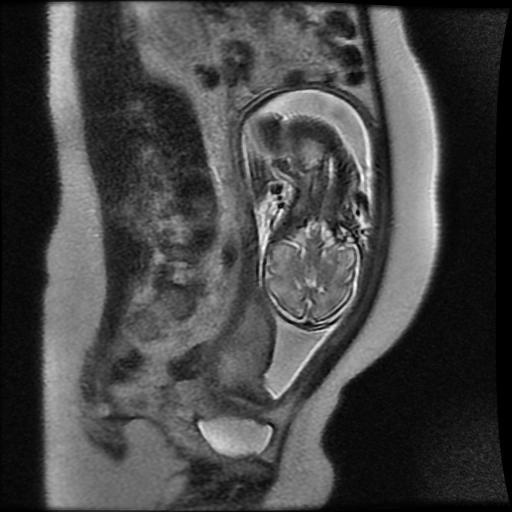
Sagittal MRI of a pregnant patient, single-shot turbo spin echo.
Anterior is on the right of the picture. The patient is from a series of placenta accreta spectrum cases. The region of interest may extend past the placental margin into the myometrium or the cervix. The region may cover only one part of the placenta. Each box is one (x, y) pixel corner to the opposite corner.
From top to bottom the placental region of interest covers roughly 25% of the picture.
Position of the placental region of interest: box (207, 289) to (272, 413).